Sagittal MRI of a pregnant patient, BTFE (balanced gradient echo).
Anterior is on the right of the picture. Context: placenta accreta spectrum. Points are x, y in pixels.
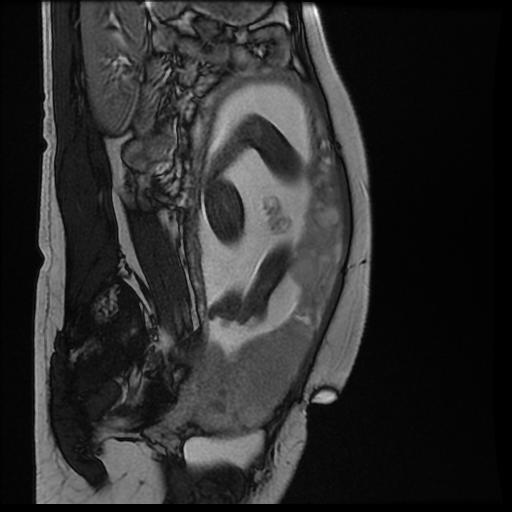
{"fetal limb": "(273, 147) and (225, 210)", "paraspinal muscle": "(91, 232)", "iliopsoas muscle": "(175, 318)", "placenta": "(289, 351) and (251, 415)", "gluteal muscle": "(83, 392)", "pubic bone": "(224, 480)"}